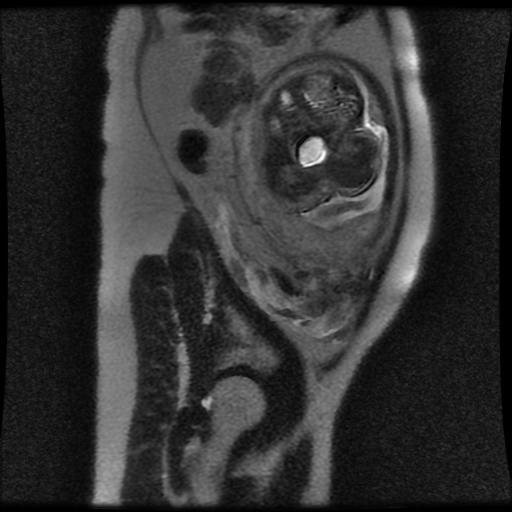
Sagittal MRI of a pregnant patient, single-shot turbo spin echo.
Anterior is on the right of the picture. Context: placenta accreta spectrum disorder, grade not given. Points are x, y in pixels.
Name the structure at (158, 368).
Gluteal muscle.
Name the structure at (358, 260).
Placenta.
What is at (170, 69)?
Maternal liver.
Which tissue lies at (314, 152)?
Fetal trunk.
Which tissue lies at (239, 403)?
Femoral head.